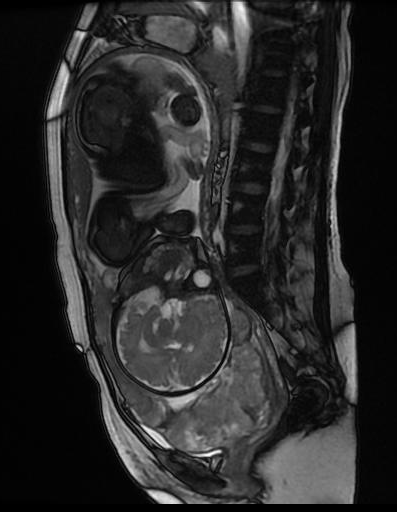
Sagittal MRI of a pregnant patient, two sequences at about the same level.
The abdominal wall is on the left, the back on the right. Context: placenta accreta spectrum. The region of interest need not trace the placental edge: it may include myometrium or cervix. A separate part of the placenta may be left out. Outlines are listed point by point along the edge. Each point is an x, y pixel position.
Image 1, BTFE (balanced gradient echo): placenta accreta region of interest, outline 94,274 110,302 107,339 115,362 125,376 174,410 216,387 233,351 235,309 252,310 264,326 287,397 269,433 238,452 217,448 192,453 176,449 132,416 97,337 92,314.
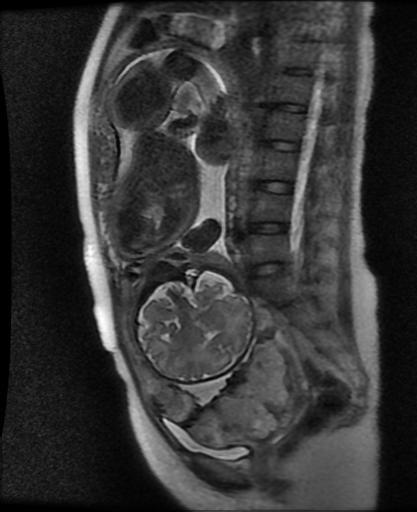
Image 2, single-shot fast spin echo: region of interest, outline 125,274 126,329 137,354 164,385 207,408 252,354 257,339 256,300 281,324 300,355 309,394 295,422 279,440 212,449 198,445 162,417 147,396 125,344.